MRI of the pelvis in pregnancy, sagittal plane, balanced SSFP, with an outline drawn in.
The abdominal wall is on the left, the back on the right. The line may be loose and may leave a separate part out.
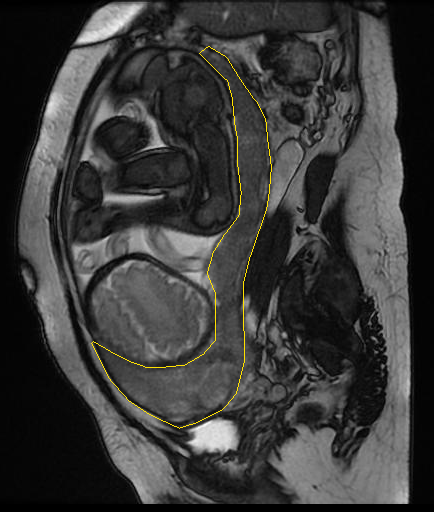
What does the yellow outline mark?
The placenta accreta region of interest. It is at most about 15% as thick as it is long. It takes up about 6% of the picture's area.